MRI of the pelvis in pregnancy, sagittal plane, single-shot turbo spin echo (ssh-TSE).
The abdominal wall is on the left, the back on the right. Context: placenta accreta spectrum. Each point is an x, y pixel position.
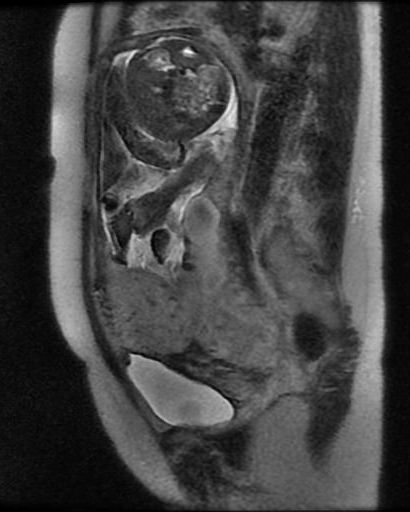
{"paraspinal muscle": "(339, 55), (329, 149) and (331, 225)", "subcutaneous fat": "(357, 268) and (357, 445)", "myometrium": "(194, 359)", "pubic bone": "(231, 446)"}